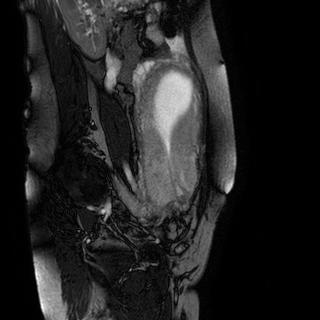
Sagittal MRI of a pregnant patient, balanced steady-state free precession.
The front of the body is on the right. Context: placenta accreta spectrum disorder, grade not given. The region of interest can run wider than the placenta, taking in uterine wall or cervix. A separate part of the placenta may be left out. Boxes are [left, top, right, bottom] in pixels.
From top to bottom the placental region of interest covers roughly 40% of the picture. At its thickest the region measures about 40% of its long extent.
Position of the placental region of interest: box [137, 88, 203, 216].